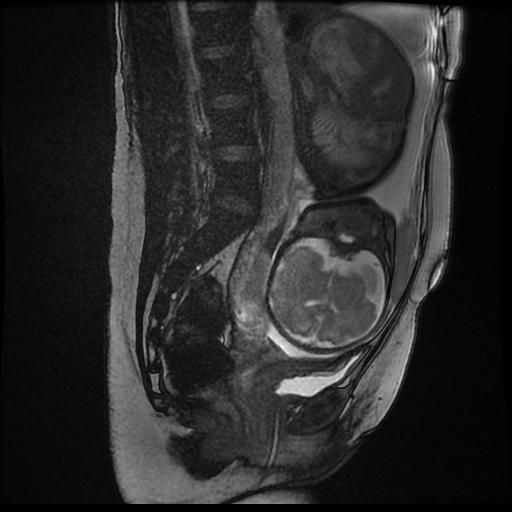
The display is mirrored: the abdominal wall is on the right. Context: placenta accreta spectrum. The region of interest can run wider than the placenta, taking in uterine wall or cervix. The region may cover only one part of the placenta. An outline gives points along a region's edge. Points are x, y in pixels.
MRI of the pelvis in pregnancy, sagittal plane, balanced turbo field echo.
Placental region of interest: outline 263,5 257,18 255,52 269,102 260,191 263,209 258,223 245,236 230,276 236,320 231,344 236,354 234,385 250,390 291,368 281,351 265,339 261,304 265,269 285,220 292,151 291,105 278,35 272,11.
The region takes up about 4% of the picture's area.